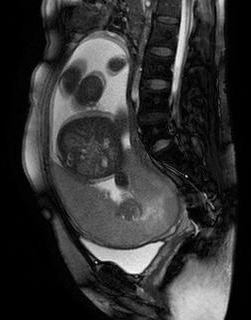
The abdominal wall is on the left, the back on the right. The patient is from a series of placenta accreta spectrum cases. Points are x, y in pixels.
Placental MRI, sagittal, balanced steady-state free precession.
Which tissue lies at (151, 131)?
Maternal vertebral body.
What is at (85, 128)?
Fetal brain.
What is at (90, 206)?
Placenta.
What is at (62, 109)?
Amniotic fluid.
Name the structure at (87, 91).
Fetal limb.